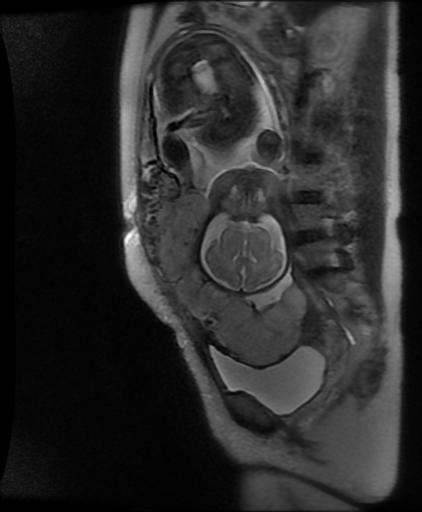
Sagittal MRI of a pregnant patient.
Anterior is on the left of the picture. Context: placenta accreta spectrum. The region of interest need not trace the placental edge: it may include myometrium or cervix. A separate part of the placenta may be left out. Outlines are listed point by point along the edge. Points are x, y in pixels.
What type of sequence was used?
Single-shot TSE.
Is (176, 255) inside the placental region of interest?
Yes, it is inside.
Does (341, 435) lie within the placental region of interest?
No.
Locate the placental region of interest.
Placental region of interest: outline 155,165 174,176 175,194 200,192 206,201 196,246 212,284 261,312 281,301 296,265 337,317 347,348 337,365 311,344 300,344 280,362 259,368 235,360 201,334 153,269 143,243 138,184.